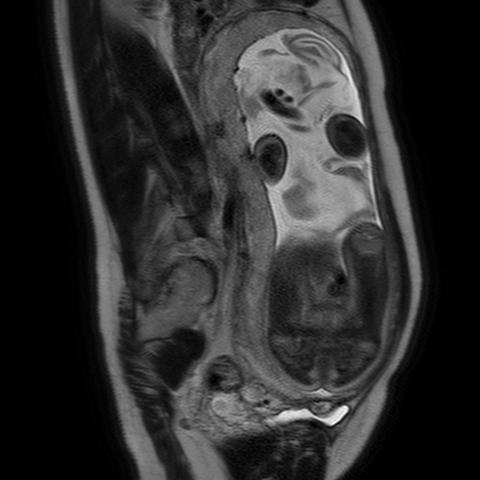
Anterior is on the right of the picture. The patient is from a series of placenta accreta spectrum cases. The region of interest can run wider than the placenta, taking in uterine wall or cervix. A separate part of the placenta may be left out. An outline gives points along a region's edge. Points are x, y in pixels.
Sagittal MRI of a pregnant patient, single-shot TSE.
Position of the placenta accreta region of interest: outline 287,7 243,12 213,35 199,73 202,103 219,168 235,195 238,264 233,337 238,360 254,381 272,393 289,400 308,400 280,382 260,353 257,314 273,236 265,196 244,137 231,71 241,49 252,41 282,26 304,25 339,45 355,76 346,39 340,32 315,14.
From top to bottom the region covers roughly 80% of the picture. It fills about 6% of the picture.